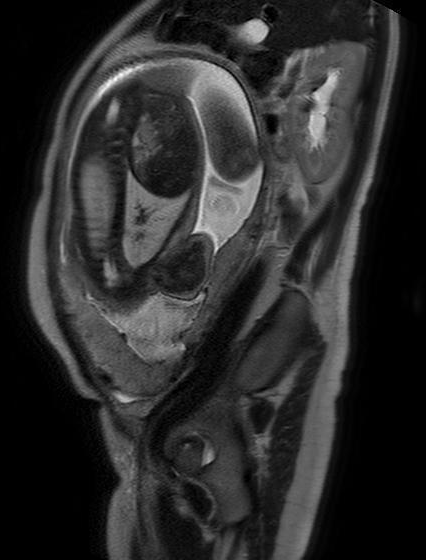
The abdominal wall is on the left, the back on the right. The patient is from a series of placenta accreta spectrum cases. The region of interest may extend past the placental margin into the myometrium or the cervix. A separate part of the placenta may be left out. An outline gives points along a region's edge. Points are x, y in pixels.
MRI of the pelvis in pregnancy, sagittal plane.
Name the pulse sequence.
Single-shot fast spin echo.
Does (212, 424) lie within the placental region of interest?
No.
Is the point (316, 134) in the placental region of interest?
No, it is outside.
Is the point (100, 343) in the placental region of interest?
Yes.
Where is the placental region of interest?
Placental region of interest: outline 258,227 249,259 186,368 167,387 156,395 128,393 99,372 78,343 66,314 58,281 58,262 85,285 85,303 98,312 135,358 146,363 173,365 187,348 187,336 203,307 222,247 238,233.